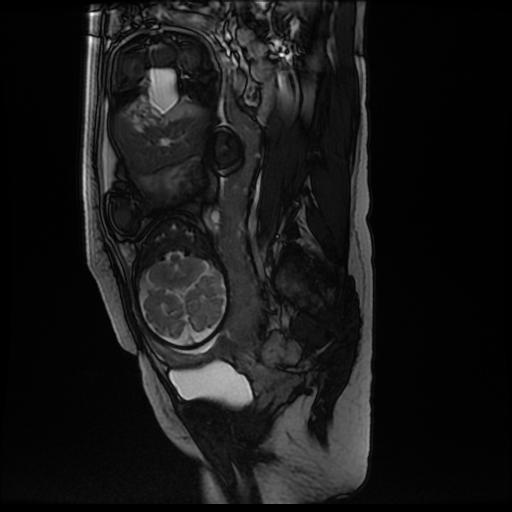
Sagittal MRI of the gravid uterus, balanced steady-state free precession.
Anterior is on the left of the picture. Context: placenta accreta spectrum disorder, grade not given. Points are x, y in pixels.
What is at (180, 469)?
Subcutaneous fat.
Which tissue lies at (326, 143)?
Paraspinal muscle.
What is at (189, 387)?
Maternal bladder.
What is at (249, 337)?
Placenta.
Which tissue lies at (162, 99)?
Fetal trunk.